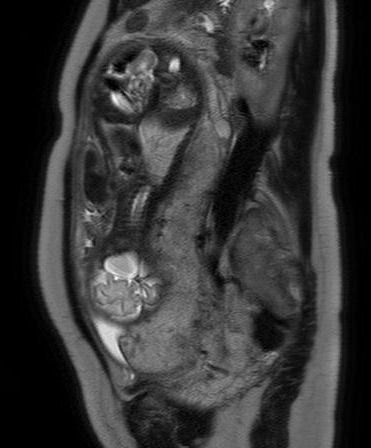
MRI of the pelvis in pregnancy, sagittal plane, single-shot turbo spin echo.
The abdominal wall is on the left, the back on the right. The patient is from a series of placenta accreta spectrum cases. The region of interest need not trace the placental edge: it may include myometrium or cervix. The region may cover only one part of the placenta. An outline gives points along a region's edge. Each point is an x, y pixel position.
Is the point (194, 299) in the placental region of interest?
Yes, it is inside.
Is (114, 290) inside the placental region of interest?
No, it is outside.
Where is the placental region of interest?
Placental region of interest: outline 212,78 226,101 230,127 202,247 220,301 218,349 195,379 156,377 129,364 119,342 129,327 151,321 168,303 173,283 161,260 161,232 203,121.